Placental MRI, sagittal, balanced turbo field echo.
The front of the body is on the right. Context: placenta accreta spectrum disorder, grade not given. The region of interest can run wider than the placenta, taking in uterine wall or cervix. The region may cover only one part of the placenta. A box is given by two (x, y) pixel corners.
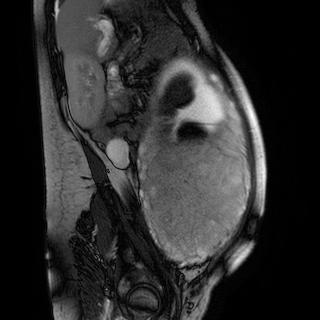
Position of the region of interest for placenta accreta: box (137, 137)-(249, 264).
From top to bottom the region covers roughly 40% of the picture.